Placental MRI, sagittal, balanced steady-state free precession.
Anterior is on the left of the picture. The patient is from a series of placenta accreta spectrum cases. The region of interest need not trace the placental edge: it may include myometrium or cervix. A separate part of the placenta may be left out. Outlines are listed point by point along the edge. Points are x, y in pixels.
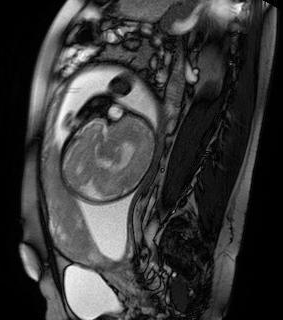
Position of the region of interest for placenta accreta: outline 50,141 57,150 59,182 79,210 96,249 106,259 120,261 133,236 133,256 125,267 106,269 78,264 61,254 51,241 39,171 41,151.
The region spans about 40% of the picture's height. It fills about 4% of the picture.